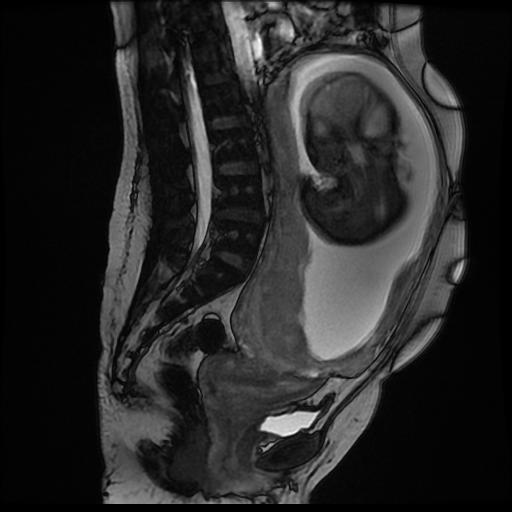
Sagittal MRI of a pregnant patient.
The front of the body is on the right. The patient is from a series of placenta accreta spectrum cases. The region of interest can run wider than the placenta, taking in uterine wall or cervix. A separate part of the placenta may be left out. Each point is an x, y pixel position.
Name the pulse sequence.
Balanced SSFP.
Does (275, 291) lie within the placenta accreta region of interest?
Yes, it is inside.
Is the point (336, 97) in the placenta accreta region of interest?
No, it lies outside the region.